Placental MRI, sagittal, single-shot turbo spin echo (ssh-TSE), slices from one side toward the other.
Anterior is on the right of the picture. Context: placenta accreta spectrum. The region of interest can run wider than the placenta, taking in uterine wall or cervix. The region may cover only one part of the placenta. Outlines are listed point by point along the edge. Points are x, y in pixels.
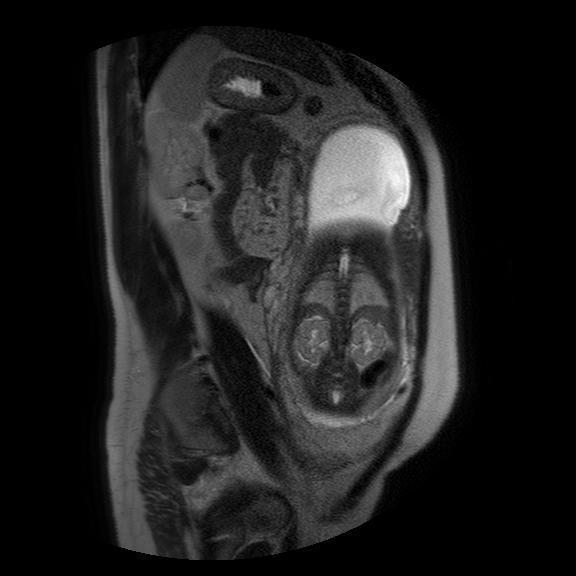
Image 1: region of interest for placenta accreta, outline (276, 376) (305, 456) (332, 461) (354, 459) (376, 444) (405, 408) (410, 388) (374, 418) (334, 430) (309, 425).
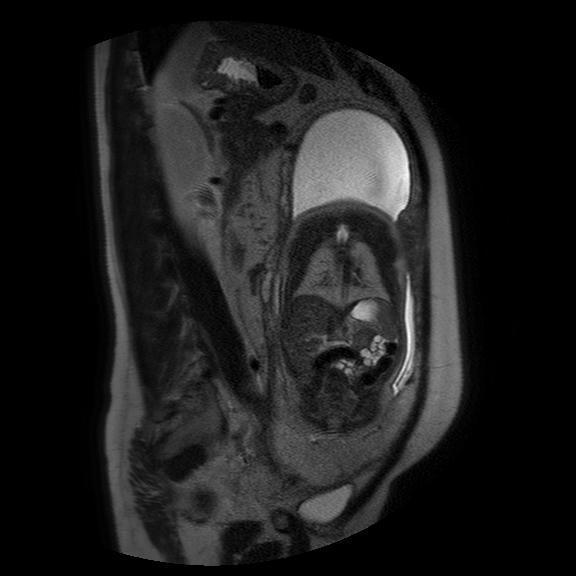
Image 2: region of interest, outline (271, 368) (272, 446) (277, 464) (292, 478) (315, 487) (343, 483) (393, 440) (406, 418) (416, 377) (403, 388) (372, 437) (314, 442) (291, 422).
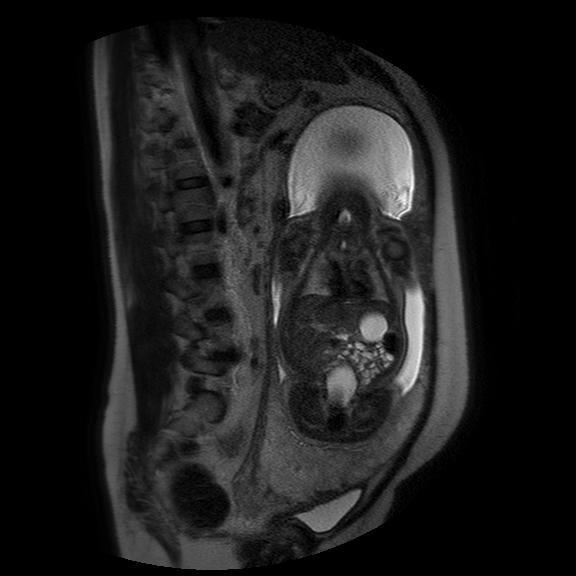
Image 3: region of interest, outline (270, 373) (266, 413) (242, 480) (245, 507) (296, 502) (365, 478) (403, 444) (424, 400) (420, 381) (376, 440) (347, 456) (340, 450) (310, 446) (290, 430).
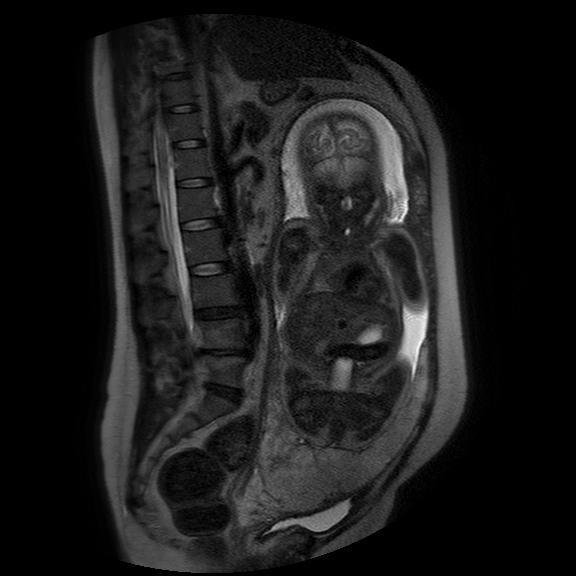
Image 4: region of interest, outline (271, 336) (263, 422) (253, 464) (235, 492) (237, 510) (248, 524) (306, 516) (361, 489) (384, 471) (418, 426) (425, 402) (425, 343) (409, 399) (369, 446) (350, 451) (302, 443) (281, 406).
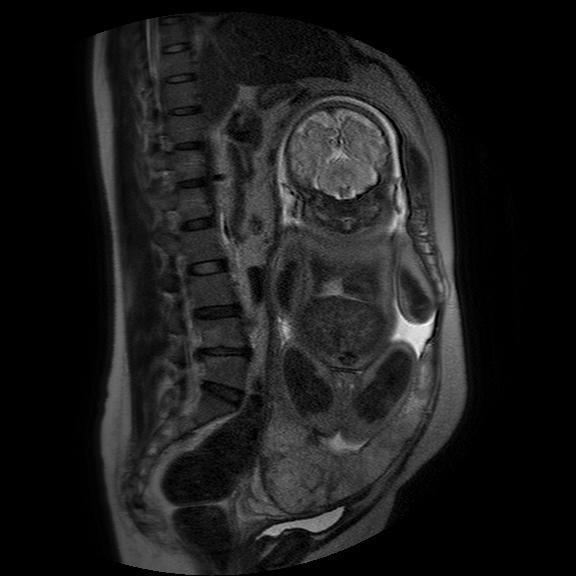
Image 5: region of interest, outline (271, 336) (267, 339) (264, 425) (258, 462) (265, 488) (276, 505) (291, 514) (313, 512) (359, 491) (393, 464) (431, 395) (434, 378) (431, 343) (404, 408) (375, 438) (339, 457) (316, 448) (312, 437) (286, 416).
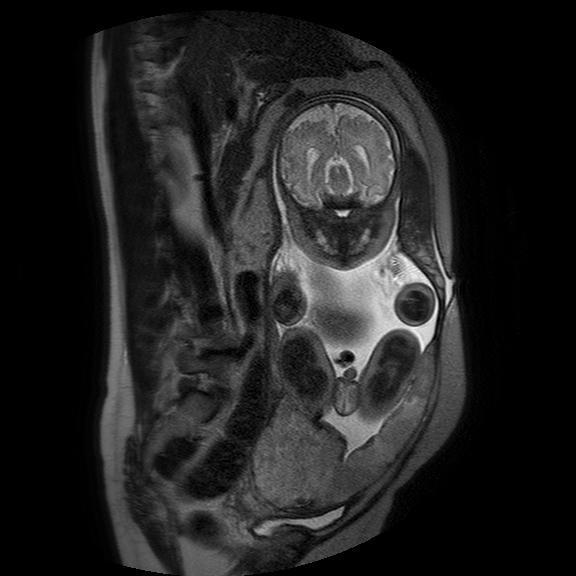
Image 6: region of interest, outline (434, 337) (399, 410) (371, 443) (349, 459) (341, 456) (343, 444) (336, 433) (271, 398) (241, 483) (227, 499) (233, 509) (253, 517) (318, 512) (380, 475) (402, 451) (430, 402).
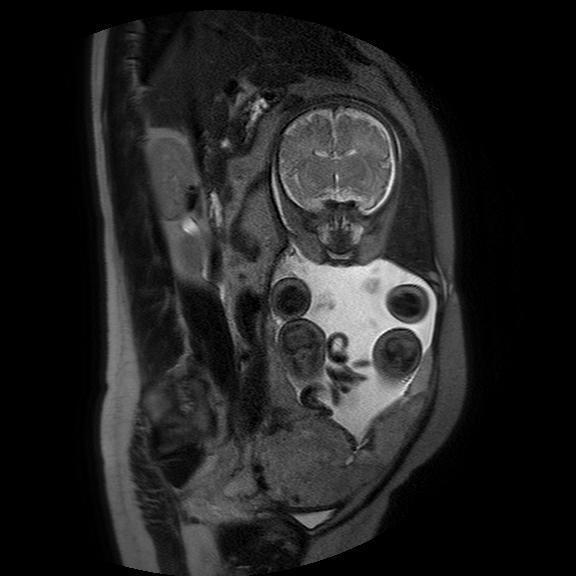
Image 7: region of interest, outline (264, 330) (268, 409) (252, 454) (258, 489) (267, 504) (293, 509) (325, 506) (381, 474) (398, 450) (421, 408) (430, 352) (409, 390) (377, 416) (357, 449) (331, 420) (297, 407) (279, 375) (271, 337).
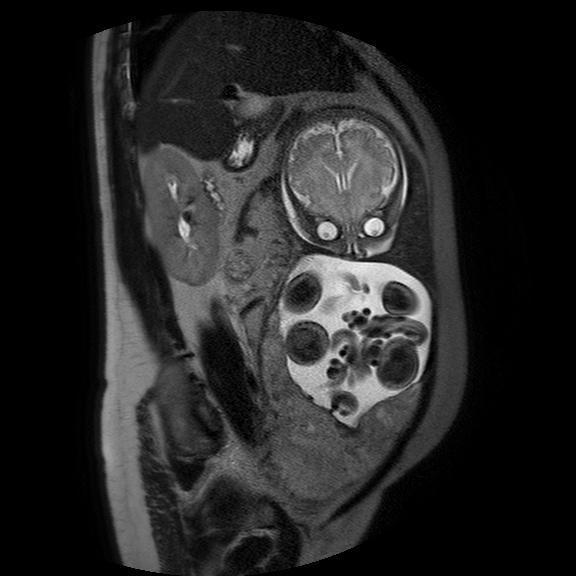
Image 8: region of interest, outline (274, 305) (267, 315) (258, 374) (266, 392) (266, 463) (290, 506) (318, 508) (363, 479) (389, 449) (419, 402) (422, 379) (374, 406) (353, 427) (342, 426) (290, 380).
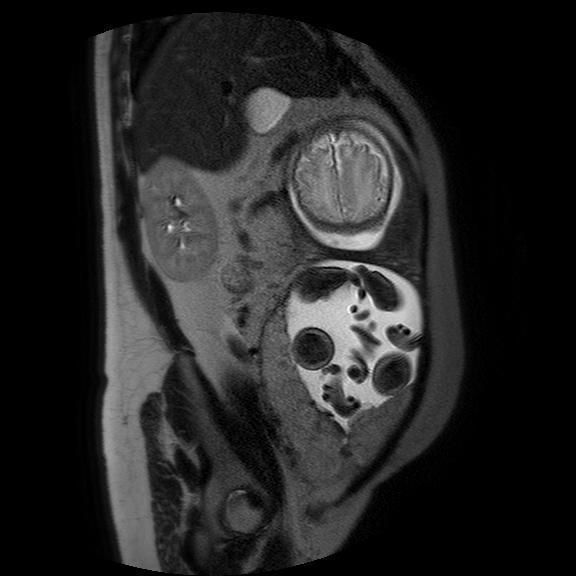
Image 9: region of interest, outline (277, 304) (262, 335) (268, 405) (299, 477) (321, 488) (380, 452) (408, 402) (412, 384) (378, 408) (361, 410) (343, 445) (334, 425) (319, 416) (301, 385).
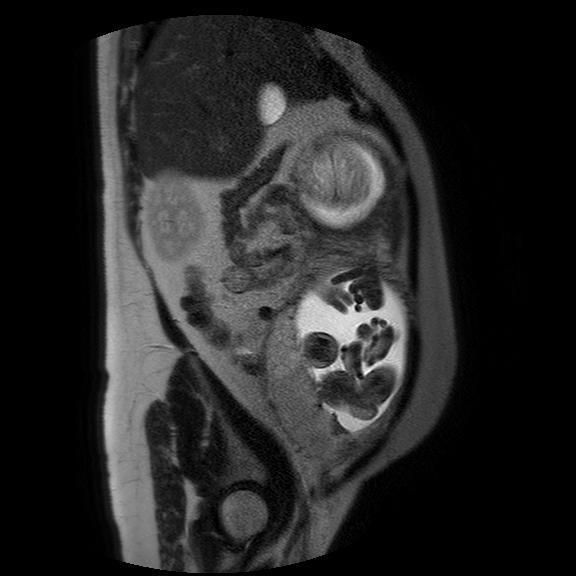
Image 10: region of interest, outline (291, 304) (275, 316) (266, 337) (264, 377) (270, 403) (287, 438) (311, 464) (329, 466) (369, 439) (383, 417) (368, 428) (351, 431) (323, 407) (294, 347).
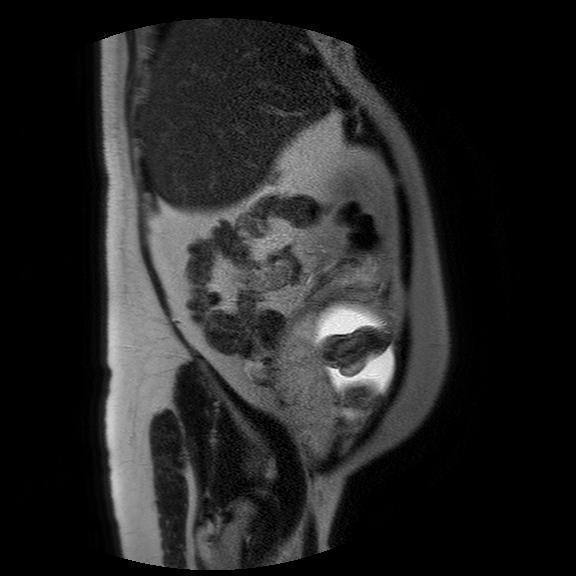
Image 11: region of interest, outline (313, 307) (298, 317) (283, 340) (281, 389) (307, 448) (320, 452) (344, 422) (315, 353) (317, 310).